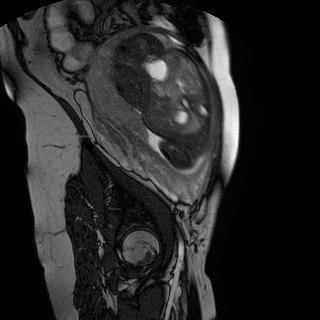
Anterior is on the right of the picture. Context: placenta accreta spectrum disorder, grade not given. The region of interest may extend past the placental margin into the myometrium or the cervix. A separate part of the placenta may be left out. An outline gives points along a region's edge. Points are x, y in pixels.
Sagittal MRI of a pregnant patient, BTFE (balanced gradient echo).
Measurements: The placenta accreta region of interest fills about 3% of the picture.
Placenta accreta region of interest: outline 134,27 99,44 87,79 99,131 115,147 130,150 147,145 144,126 139,115 115,92 110,65 111,52.